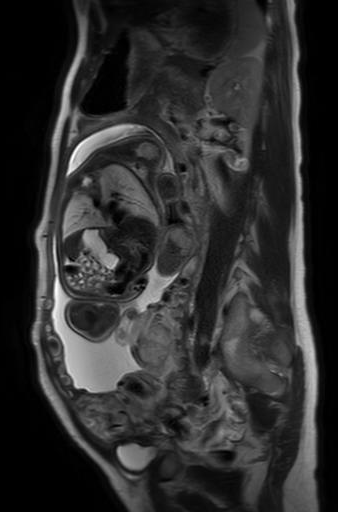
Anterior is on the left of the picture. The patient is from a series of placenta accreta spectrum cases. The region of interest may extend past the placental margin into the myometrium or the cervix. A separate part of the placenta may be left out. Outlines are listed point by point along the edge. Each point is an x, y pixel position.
Sagittal MRI of the gravid uterus, single-shot turbo spin echo (ssh-TSE).
Placental region of interest: outline 179,277 191,282 188,368 223,378 214,431 187,449 106,443 83,427 58,379 83,395 112,394 116,382 141,370 131,315 153,305.
The region takes up about 8% of the picture's area. It spans about 35% of the picture's height.